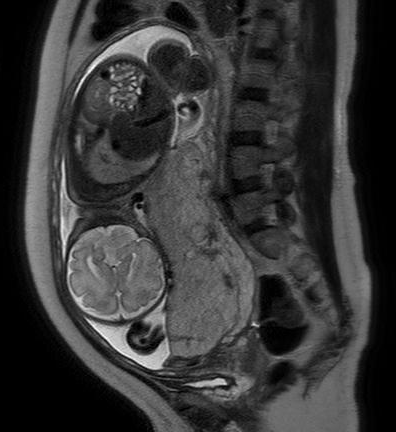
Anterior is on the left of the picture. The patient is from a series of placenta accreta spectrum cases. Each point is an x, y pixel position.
Placental MRI, sagittal, single-shot turbo spin echo.
Position of the paraspinal muscle: (322, 27), (316, 110) and (319, 233).
Position of the amniotic fluid: (139, 43).
Position of the maternal vertebral body: (245, 160).
Position of the fetal trunk: (105, 166).
Position of the placenta: (196, 310).